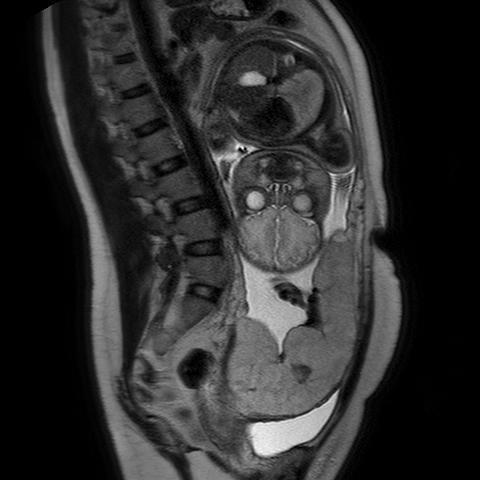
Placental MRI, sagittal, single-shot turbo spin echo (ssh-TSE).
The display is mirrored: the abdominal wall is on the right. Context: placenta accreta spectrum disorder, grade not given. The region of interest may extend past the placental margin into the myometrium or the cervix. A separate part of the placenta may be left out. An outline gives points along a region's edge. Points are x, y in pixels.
Placenta accreta region of interest: outline (358, 226) (332, 235) (316, 265) (320, 330) (287, 333) (281, 359) (262, 324) (246, 317) (223, 324) (198, 399) (200, 419) (212, 432) (234, 437) (249, 420) (298, 415) (331, 394) (353, 352) (363, 314).
From top to bottom the region covers roughly 45% of the picture.